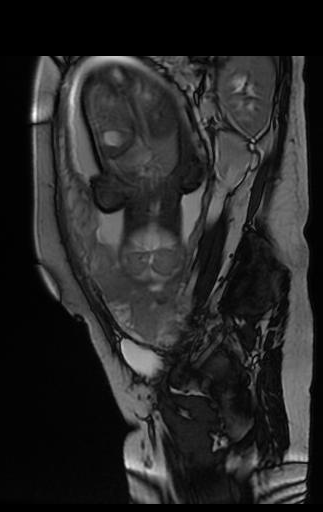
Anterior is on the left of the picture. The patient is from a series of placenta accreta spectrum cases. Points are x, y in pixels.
MRI of the pelvis in pregnancy, sagittal plane, BTFE (balanced gradient echo).
Fetal trunk: (106, 112) and (163, 150).
Maternal kidney: (256, 127).
Placenta: (88, 255) and (121, 290).
Hip bone: (248, 293).
Iliopsoas muscle: (208, 340).
Subcutaneous fat: (292, 347).
Gluteal muscle: (265, 411).
Hip or thigh muscle: (200, 474).